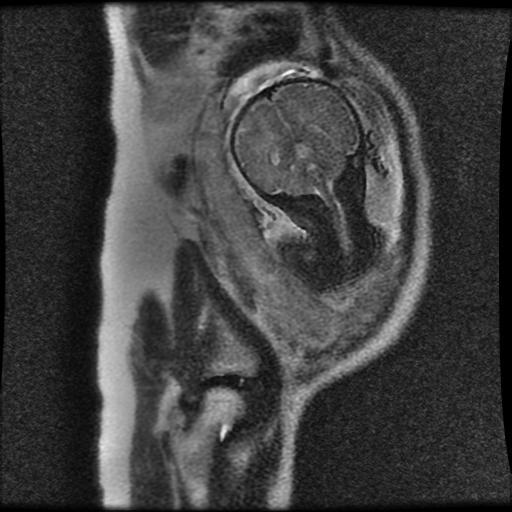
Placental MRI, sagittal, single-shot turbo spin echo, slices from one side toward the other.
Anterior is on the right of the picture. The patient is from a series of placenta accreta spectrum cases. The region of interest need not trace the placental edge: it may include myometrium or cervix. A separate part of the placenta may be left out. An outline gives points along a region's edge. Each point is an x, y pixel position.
Image 1: region of interest for placenta accreta, outline 226,83 199,116 194,142 206,214 266,320 301,355 343,347 380,320 403,263 364,297 336,310 280,272 225,166 220,124.
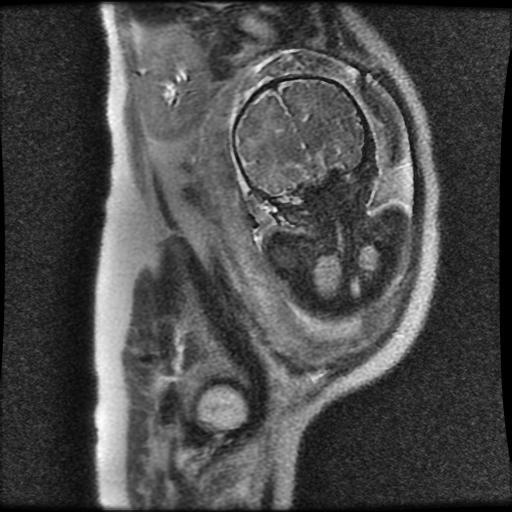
Image 2: region of interest, outline 242,65 215,95 200,141 198,184 275,350 284,361 302,372 340,360 359,349 312,342 293,307 277,291 258,254 228,163 226,125 243,78.
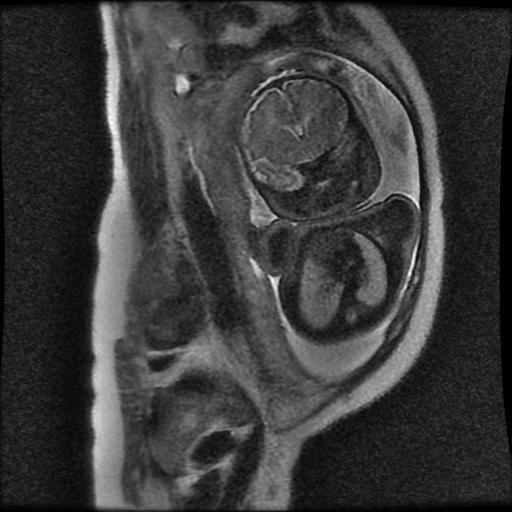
Image 3: region of interest, outline 260,66 241,70 223,84 207,149 210,178 246,301 249,346 269,386 299,395 323,391 291,356 268,281 261,266 246,252 243,192 229,159 232,124 244,90 264,77.
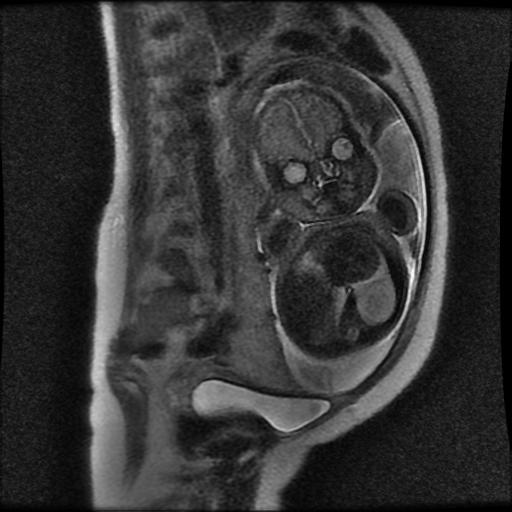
Image 4: region of interest, outline 258,182 245,185 238,225 237,218 237,284 221,366 251,386 296,393 279,363 265,274 253,244.
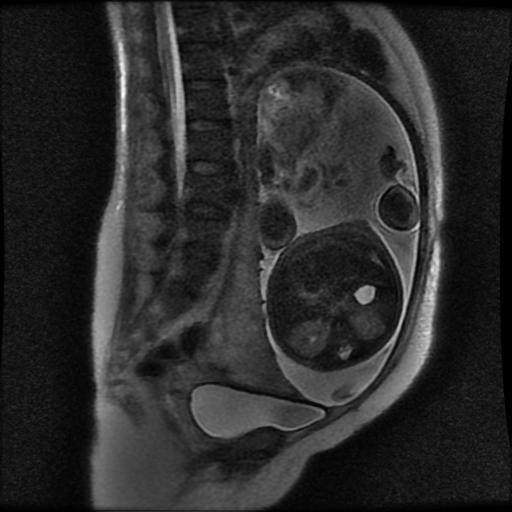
Image 5: region of interest, outline 256,81 250,81 243,99 241,224 226,282 199,352 199,371 217,381 302,397 280,374 268,344 259,297 250,167.
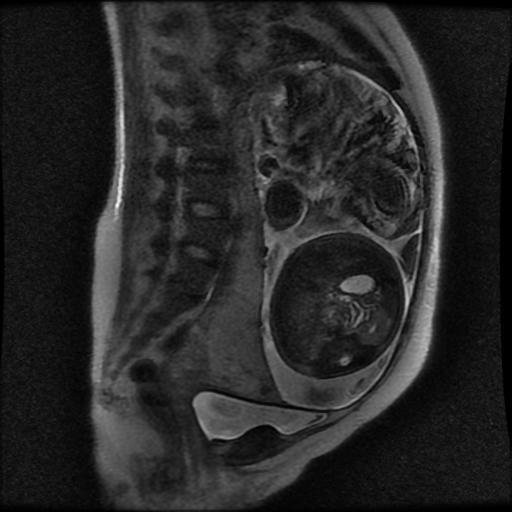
Image 6: region of interest, outline 230,117 230,155 238,199 233,243 204,312 183,338 161,379 171,395 215,389 279,403 259,339 260,214 250,133 241,119.
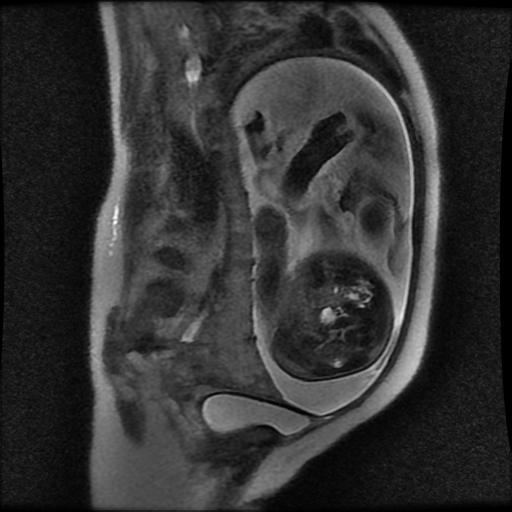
Image 7: region of interest, outline 226,120 221,155 229,212 222,273 203,324 168,369 174,399 204,384 278,400 252,347 251,225 239,151.
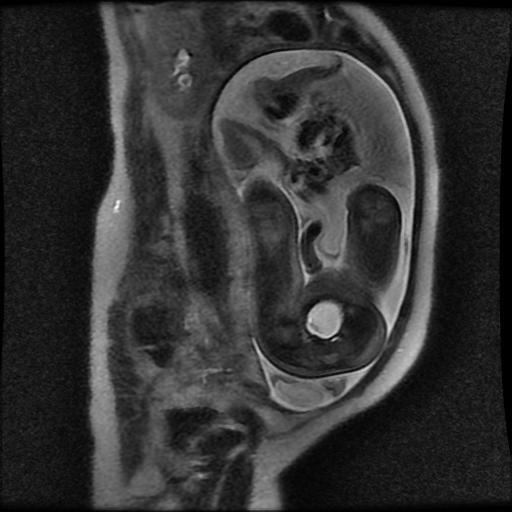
Image 8: region of interest, outline 206,127 216,203 227,230 234,359 246,384 263,389 264,381 246,319 249,232 239,201 221,171.